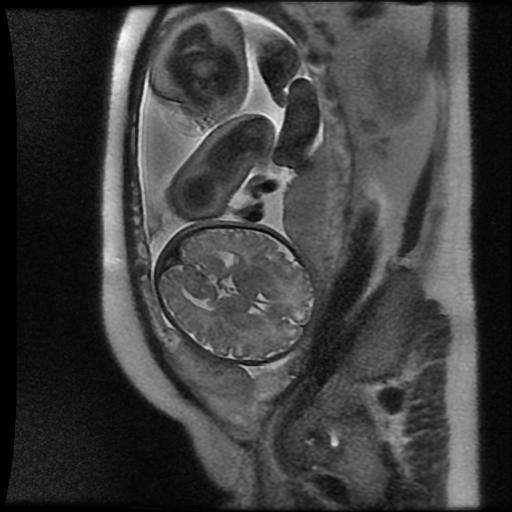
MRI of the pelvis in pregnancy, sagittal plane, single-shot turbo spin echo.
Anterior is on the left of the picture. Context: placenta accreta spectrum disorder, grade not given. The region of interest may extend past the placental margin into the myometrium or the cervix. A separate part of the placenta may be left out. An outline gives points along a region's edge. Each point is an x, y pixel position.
Placenta accreta region of interest: outline 329,135 349,140 351,177 346,230 311,343 299,372 261,411 224,405 201,393 179,370 173,350 182,340 197,353 255,379 279,367 294,352 313,306 316,281 286,229 286,196.
At its thickest the region measures about 20% of its long extent.